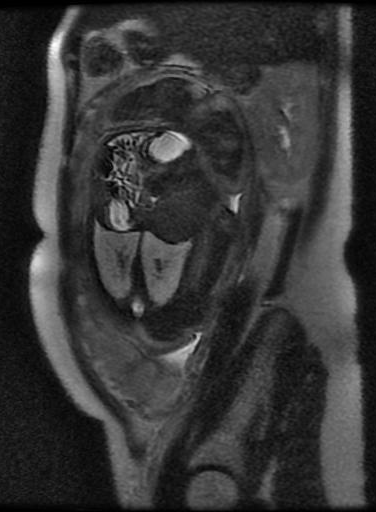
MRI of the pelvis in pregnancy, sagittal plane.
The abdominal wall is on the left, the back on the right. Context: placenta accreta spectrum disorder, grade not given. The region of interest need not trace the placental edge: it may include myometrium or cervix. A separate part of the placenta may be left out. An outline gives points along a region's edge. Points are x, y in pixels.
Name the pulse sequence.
Single-shot TSE.
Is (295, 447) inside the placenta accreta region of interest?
No, it lies outside the region.
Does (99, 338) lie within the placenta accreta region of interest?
Yes, it is inside.
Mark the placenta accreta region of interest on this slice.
Placenta accreta region of interest: outline 93,147 84,174 82,209 92,298 123,346 154,372 177,377 199,375 188,396 171,411 140,414 100,379 83,343 72,296 69,204 79,164.